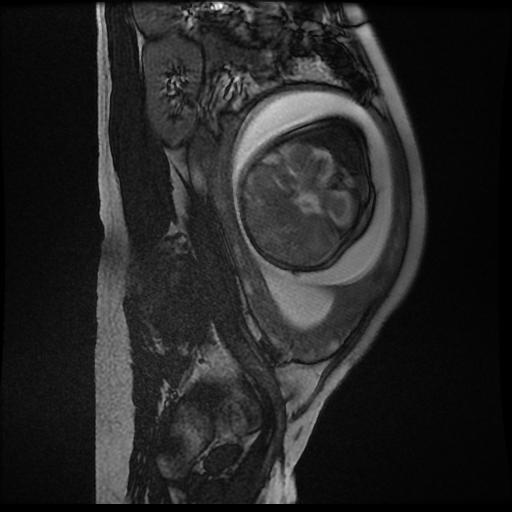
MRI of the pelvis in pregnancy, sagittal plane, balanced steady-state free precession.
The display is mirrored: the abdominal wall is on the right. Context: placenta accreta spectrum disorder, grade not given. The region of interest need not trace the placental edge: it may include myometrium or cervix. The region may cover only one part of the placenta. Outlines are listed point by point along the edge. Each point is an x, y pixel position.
Placental region of interest: outline 236,242 236,264 251,309 265,334 287,358 307,364 327,358 373,304 379,283 370,268 359,279 331,286 339,296 320,324 306,330 295,328 281,316 253,260.
- The region takes up about 2% of the picture's area.
- From top to bottom the region covers roughly 25% of the picture.